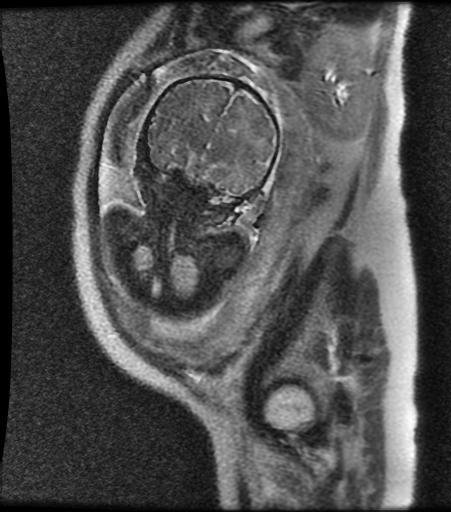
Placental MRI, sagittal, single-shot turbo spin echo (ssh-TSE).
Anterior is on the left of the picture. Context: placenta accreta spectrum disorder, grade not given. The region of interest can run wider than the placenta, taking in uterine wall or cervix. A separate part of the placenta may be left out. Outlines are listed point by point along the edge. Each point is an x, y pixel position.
At its thickest the placenta accreta region of interest measures about 10% of its long extent.
{"placenta accreta region of interest": "outline 269,65 296,95 311,141 313,184 236,350 227,361 209,372 171,360 152,349 199,342 218,307 234,291 253,254 283,163 285,125 268,78"}